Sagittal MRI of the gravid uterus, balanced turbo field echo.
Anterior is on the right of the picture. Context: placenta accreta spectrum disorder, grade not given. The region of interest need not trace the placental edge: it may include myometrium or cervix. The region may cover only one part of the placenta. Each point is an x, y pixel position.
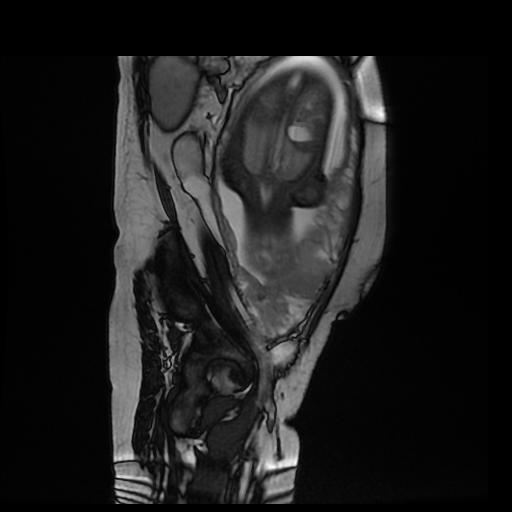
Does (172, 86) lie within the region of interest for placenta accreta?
No, it is outside.
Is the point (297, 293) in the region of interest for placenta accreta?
Yes.